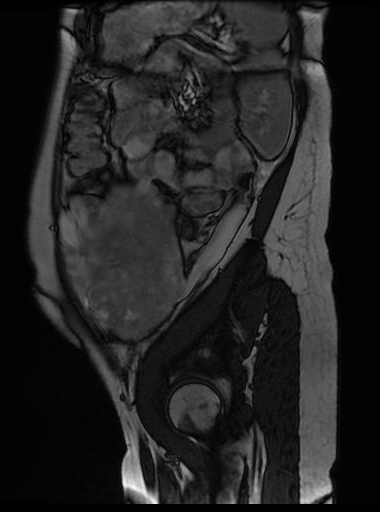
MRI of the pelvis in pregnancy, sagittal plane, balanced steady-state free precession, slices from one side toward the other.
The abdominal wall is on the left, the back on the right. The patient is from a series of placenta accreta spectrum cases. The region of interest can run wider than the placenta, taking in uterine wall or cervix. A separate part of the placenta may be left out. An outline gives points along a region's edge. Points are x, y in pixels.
Image 1: placental region of interest, outline 139,183 171,197 180,235 171,274 173,307 142,335 126,339 106,329 91,303 80,241 105,207.
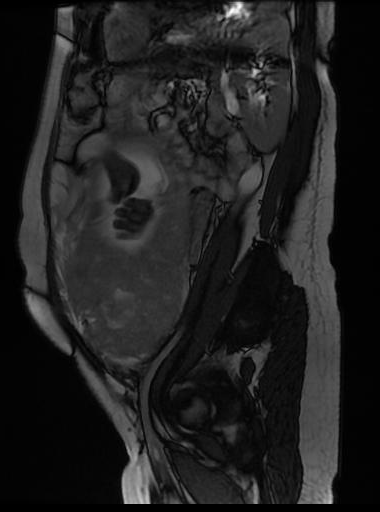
Image 2: region of interest, outline 174,181 184,185 187,203 179,311 154,349 114,356 81,326 70,294 71,258 97,206 97,228 113,245 130,255 144,248.
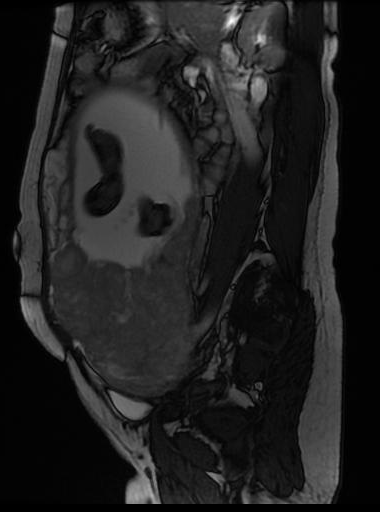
Image 3: region of interest, outline 193,193 199,208 184,257 181,362 160,377 126,375 95,360 74,338 54,303 55,270 72,232 91,260 159,262 185,224.
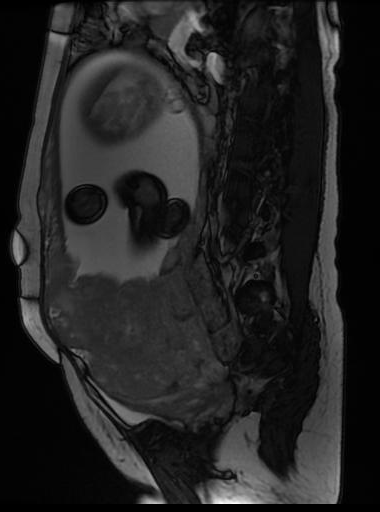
Image 4: region of interest, outline 202,204 201,236 186,274 200,329 229,381 222,402 203,413 177,417 134,409 95,384 48,324 44,257 48,263 58,238 74,283 78,277 110,278 115,286 139,278 150,282 193,233.
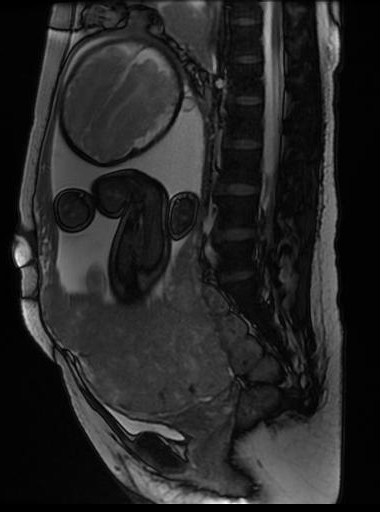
Image 5: region of interest, outline 202,204 199,287 238,387 232,412 207,440 112,409 56,339 41,300 58,238 55,278 62,292 116,314 151,308 173,287 178,256.
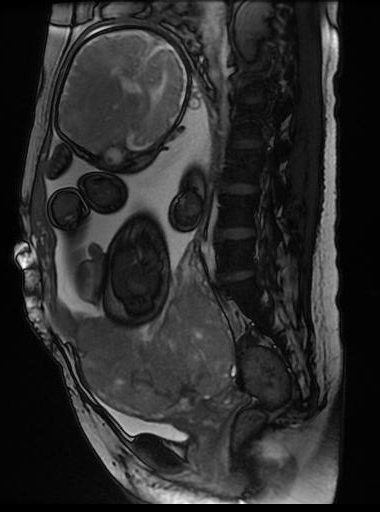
Image 6: region of interest, outline 196,241 231,333 235,370 229,378 249,397 221,427 139,418 98,398 59,313 62,305 72,319 110,319 153,340 174,306.
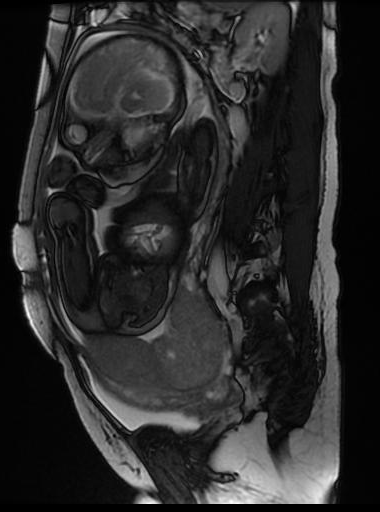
Image 7: region of interest, outline 193,261 230,329 231,379 242,390 237,406 213,416 122,399 101,383 83,335 154,341 173,327 173,305.